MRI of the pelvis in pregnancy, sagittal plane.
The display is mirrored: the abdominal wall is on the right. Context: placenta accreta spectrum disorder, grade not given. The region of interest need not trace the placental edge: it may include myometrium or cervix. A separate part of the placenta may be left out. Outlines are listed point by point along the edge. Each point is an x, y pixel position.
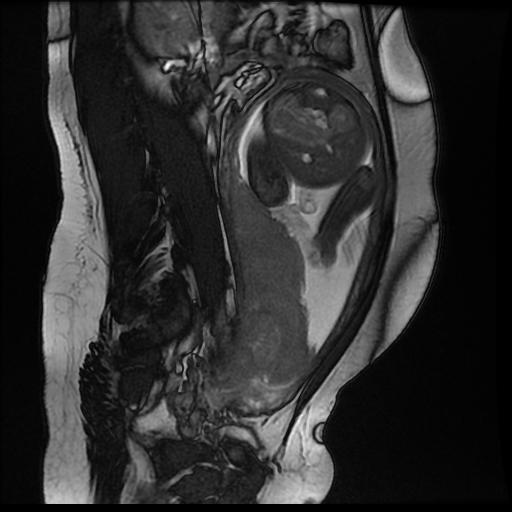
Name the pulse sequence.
Balanced steady-state free precession.
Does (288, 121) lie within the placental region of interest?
No.
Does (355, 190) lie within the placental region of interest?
No, it lies outside the region.
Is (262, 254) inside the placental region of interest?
Yes.
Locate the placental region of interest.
Placental region of interest: outline 225,166 218,174 238,304 204,394 216,409 255,414 291,399 317,363 302,337 299,248.